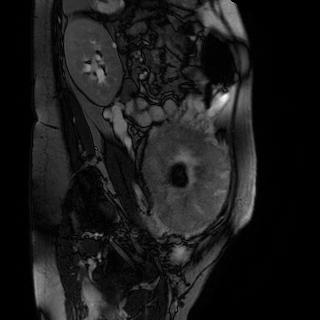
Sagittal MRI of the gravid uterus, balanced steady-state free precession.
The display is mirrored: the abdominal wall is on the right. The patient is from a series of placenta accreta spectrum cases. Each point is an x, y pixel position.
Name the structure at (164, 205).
Placenta.
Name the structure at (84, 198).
Hip bone.
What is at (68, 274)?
Gluteal muscle.
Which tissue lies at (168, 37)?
Maternal bowel.
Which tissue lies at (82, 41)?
Maternal kidney.